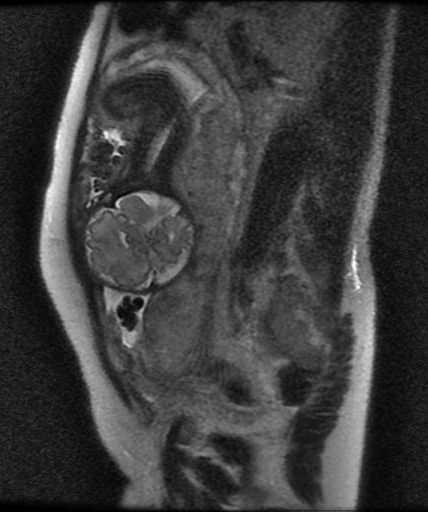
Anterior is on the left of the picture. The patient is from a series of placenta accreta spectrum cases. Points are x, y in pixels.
Placental MRI, sagittal, single-shot TSE.
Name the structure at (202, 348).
Placenta.
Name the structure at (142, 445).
Subcutaneous fat.
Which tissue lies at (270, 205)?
Iliopsoas muscle.
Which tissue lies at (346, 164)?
Paraspinal muscle.
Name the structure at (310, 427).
Gluteal muscle.